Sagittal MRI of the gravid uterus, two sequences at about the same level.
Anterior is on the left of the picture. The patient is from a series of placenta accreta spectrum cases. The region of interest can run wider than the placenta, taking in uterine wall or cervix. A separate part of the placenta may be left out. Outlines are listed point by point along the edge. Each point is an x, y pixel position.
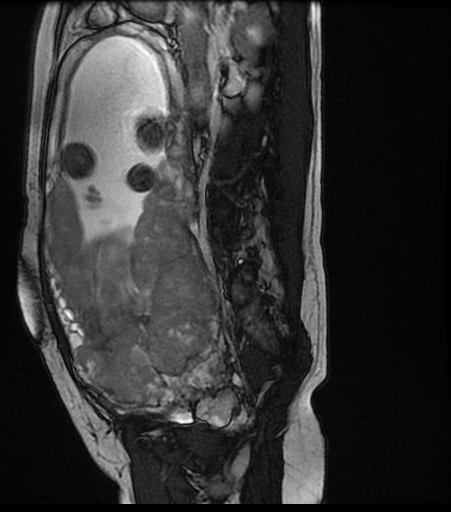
Image 1, balanced SSFP: placenta accreta region of interest, outline 181,111 195,162 193,227 222,312 227,379 201,401 130,410 85,390 78,377 48,278 46,213 61,176 79,223 80,260 91,292 112,312 133,303 140,293 135,237.
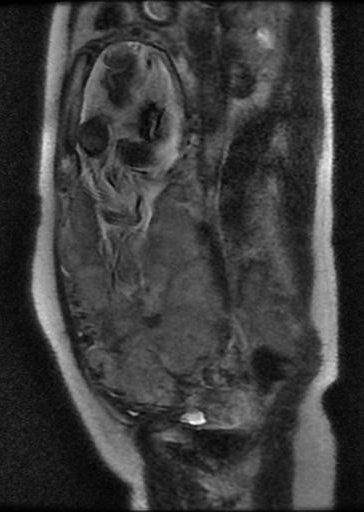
Image 2, single-shot fast spin echo: region of interest, outline 192,122 207,252 233,334 222,378 193,387 177,411 137,408 108,392 79,338 61,259 67,192 72,169 94,204 102,251 122,292 140,291 153,198 172,177.